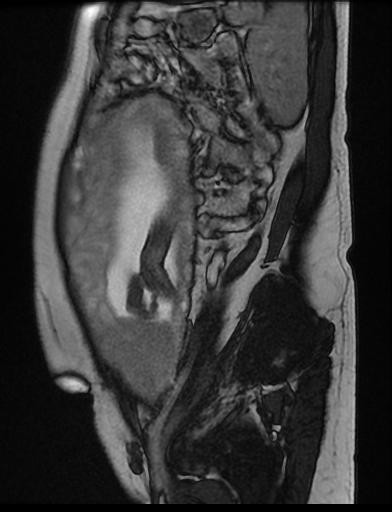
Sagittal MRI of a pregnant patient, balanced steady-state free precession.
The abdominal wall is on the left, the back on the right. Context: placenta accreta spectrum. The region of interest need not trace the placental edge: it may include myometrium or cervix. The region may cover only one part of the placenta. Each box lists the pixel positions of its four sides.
Position of the placenta accreta region of interest: box left=89, top=317, right=178, bottom=403.
From top to bottom the region covers roughly 15% of the picture.